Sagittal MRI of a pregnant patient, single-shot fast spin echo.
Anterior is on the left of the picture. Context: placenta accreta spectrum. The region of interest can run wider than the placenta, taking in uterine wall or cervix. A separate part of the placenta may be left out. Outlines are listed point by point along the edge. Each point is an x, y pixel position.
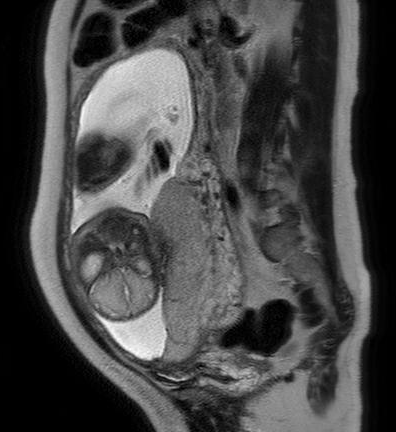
The placenta accreta region of interest is at most about 35% as thick as it is long. It fills about 7% of the picture.
Position of the placenta accreta region of interest: outline 202,170 218,172 240,266 241,306 228,327 208,337 197,361 172,372 159,368 168,343 164,298 171,238 155,204 169,182.